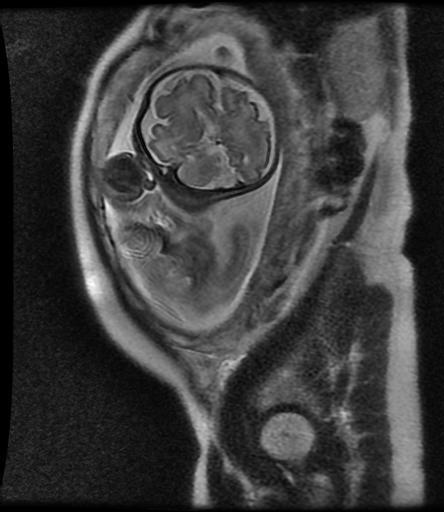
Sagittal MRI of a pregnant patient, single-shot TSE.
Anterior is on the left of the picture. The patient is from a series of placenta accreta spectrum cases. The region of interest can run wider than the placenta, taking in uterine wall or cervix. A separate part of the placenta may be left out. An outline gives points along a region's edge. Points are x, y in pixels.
Placental region of interest: outline (259, 26) (309, 64) (321, 100) (311, 241) (302, 275) (269, 327) (240, 352) (209, 353) (201, 351) (223, 336) (254, 283) (286, 165) (281, 108) (249, 65) (251, 33).
The region is at most about 15% as thick as it is long.